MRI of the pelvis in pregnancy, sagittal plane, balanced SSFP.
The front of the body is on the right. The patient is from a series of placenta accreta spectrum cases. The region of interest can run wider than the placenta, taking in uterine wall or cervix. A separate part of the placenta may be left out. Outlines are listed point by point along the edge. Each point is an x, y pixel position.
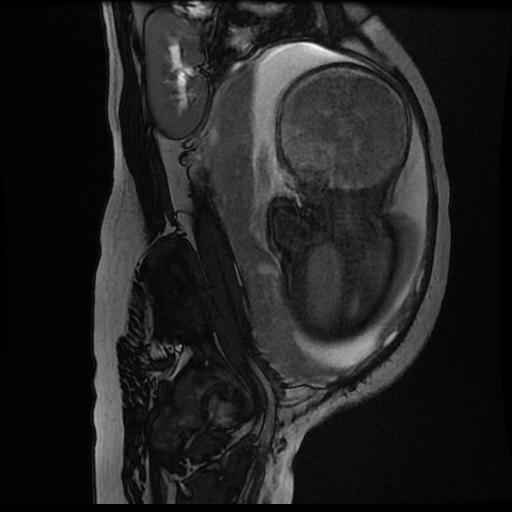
Position of the region of interest for placenta accreta: outline 252,62 225,78 210,105 205,131 210,199 233,245 261,352 288,387 322,387 351,371 313,364 296,342 276,264 255,240 248,158.
The region spans about 65% of the picture's height.